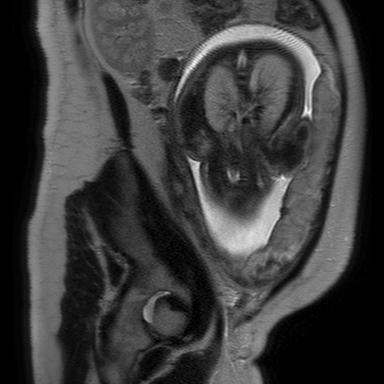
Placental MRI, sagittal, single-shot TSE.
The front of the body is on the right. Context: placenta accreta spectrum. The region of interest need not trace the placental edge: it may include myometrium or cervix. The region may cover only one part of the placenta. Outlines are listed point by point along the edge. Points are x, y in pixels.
The region of interest for placenta accreta takes up about 5% of the picture's area.
Position of the region of interest for placenta accreta: outline 322,57 324,70 317,80 312,105 314,132 309,156 288,193 286,217 276,226 266,248 253,255 245,267 244,273 251,287 269,284 291,263 317,220 322,205 342,102 336,73.